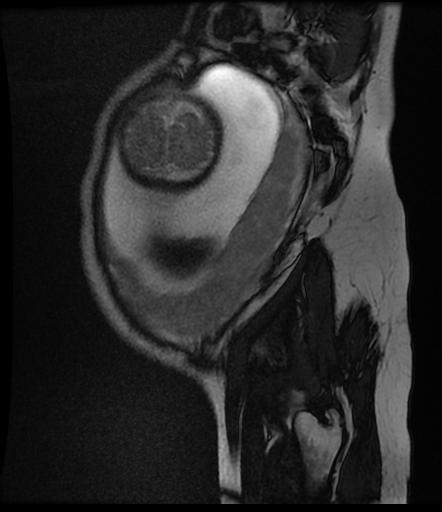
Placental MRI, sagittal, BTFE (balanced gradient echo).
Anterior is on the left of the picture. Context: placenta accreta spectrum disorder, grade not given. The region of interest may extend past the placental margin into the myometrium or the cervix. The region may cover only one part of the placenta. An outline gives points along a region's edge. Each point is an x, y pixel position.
The region of interest for placenta accreta takes up about 6% of the picture's area. It spans about 50% of the picture's height.
Position of the region of interest for placenta accreta: outline 288,91 312,152 301,194 259,290 216,341 203,336 198,349 191,352 166,343 141,328 111,294 97,212 111,256 127,262 139,285 174,299 192,292 219,265 265,178 283,136 287,116 284,93.